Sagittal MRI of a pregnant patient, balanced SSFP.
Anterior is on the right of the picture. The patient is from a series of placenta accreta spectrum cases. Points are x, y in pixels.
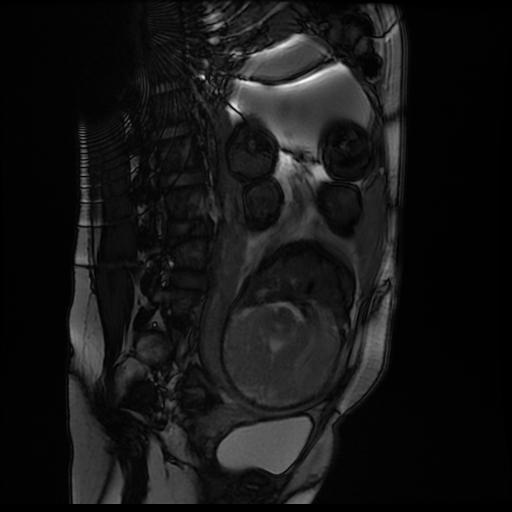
Position of the amniotic fluid: (307, 114).
Position of the paraspinal muscle: (141, 141) and (122, 238).
Position of the fetal limb: (341, 202).
Position of the myometrium: (225, 228).
Position of the gluteal muscle: (126, 433).